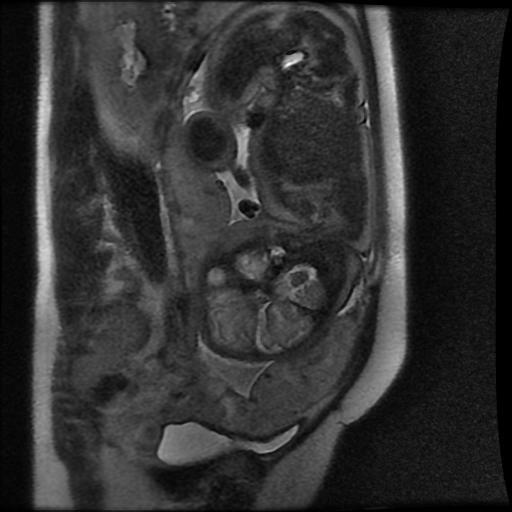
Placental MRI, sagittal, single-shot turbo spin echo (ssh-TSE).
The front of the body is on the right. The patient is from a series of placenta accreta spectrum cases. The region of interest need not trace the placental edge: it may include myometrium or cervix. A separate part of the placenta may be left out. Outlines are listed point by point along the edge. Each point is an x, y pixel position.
The placental region of interest spans about 60% of the picture's height.
Position of the placental region of interest: outline 176,125 165,155 167,203 177,253 170,404 178,415 193,417 224,434 266,438 299,422 322,404 346,369 360,317 355,310 338,319 311,354 271,365 257,379 252,399 241,397 209,371 197,348 195,279 221,231 227,195 216,178 191,159.